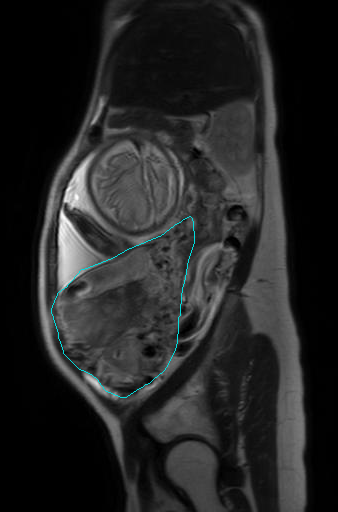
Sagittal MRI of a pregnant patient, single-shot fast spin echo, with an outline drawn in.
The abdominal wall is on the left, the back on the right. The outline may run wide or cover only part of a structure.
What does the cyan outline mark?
The placenta accreta region of interest. From top to bottom the region covers roughly 35% of the picture.